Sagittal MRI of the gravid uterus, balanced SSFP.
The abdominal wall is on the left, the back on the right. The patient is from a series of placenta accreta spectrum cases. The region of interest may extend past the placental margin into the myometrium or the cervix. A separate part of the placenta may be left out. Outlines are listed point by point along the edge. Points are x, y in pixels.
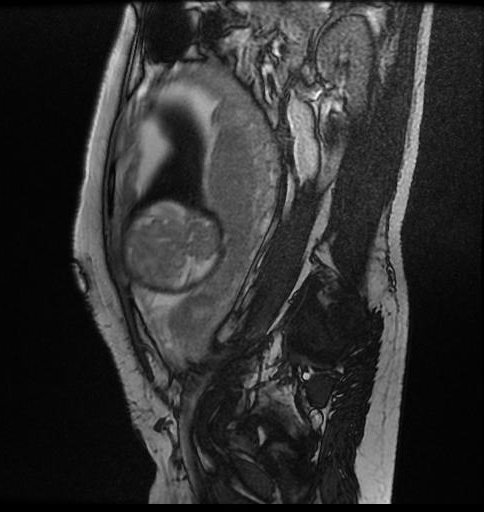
The region of interest for placenta accreta fills about 5% of the picture. It is at most about 25% as thick as it is long.
Position of the region of interest for placenta accreta: outline (256, 109) (279, 146) (272, 219) (207, 349) (198, 362) (185, 357) (181, 369) (158, 350) (145, 318) (151, 311) (172, 310) (180, 298) (200, 290) (223, 259) (225, 230) (210, 189) (209, 161) (223, 124).